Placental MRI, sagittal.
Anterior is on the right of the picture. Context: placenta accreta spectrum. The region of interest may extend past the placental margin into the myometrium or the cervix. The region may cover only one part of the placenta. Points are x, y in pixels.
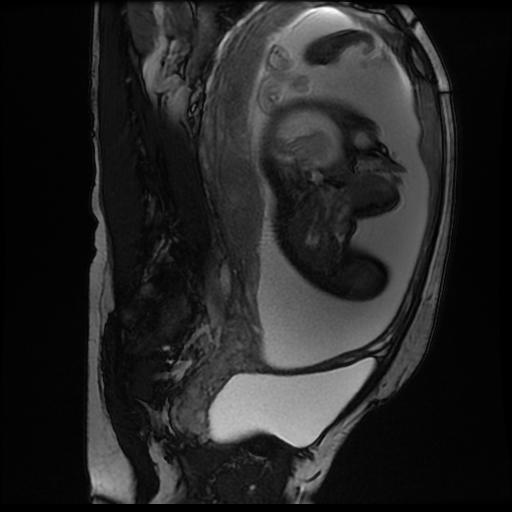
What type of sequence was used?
Balanced steady-state free precession.
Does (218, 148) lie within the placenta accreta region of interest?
Yes, it lies within the region.
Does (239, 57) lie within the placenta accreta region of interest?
Yes, it is inside.
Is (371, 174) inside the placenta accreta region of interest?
No.